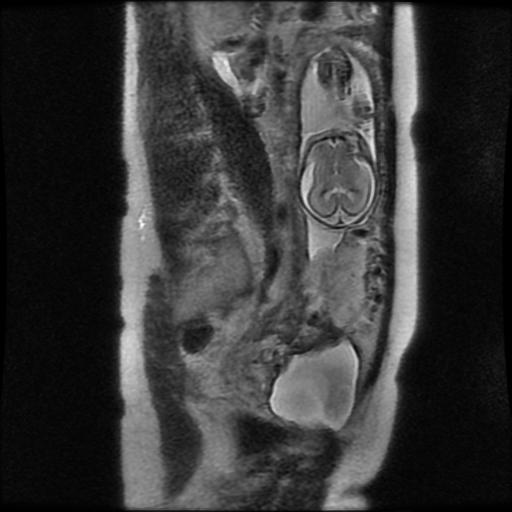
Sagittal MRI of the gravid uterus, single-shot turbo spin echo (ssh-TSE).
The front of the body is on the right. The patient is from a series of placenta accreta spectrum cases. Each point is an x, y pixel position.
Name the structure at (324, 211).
Fetal brain.
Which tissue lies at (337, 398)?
Maternal bladder.
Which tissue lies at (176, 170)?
Paraspinal muscle.
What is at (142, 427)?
Subcutaneous fat.